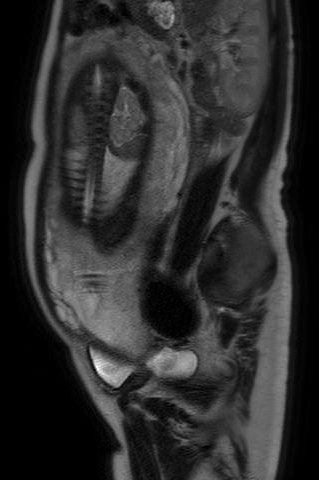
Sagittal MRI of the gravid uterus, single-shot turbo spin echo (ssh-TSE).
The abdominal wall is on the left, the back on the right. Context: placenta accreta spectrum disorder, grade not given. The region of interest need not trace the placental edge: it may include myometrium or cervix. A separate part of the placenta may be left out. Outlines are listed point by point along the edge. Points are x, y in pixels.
The placental region of interest spans about 70% of the picture's height. It fills about 11% of the picture.
Placental region of interest: outline 128,28 154,41 186,96 186,157 176,200 156,230 139,277 140,332 135,357 120,354 83,328 75,330 52,307 42,255 42,234 56,185 57,215 62,227 85,238 94,257 118,255 142,206 153,159 157,111 143,78 121,54 118,33.